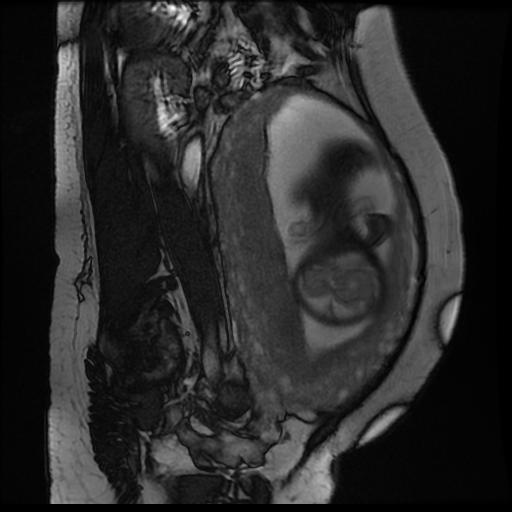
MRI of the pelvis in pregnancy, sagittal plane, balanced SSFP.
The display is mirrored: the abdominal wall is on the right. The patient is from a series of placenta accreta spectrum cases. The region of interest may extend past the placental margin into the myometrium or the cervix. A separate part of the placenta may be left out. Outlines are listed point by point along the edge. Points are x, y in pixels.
Position of the placenta accreta region of interest: outline 276,85 247,97 230,114 208,181 218,214 237,358 261,420 280,422 286,414 317,418 350,394 387,355 413,307 418,251 412,227 399,223 393,274 378,320 335,353 307,352 283,275 275,217 262,182 265,125 278,97.
- The region spans about 65% of the picture's height.
- It takes up about 10% of the picture's area.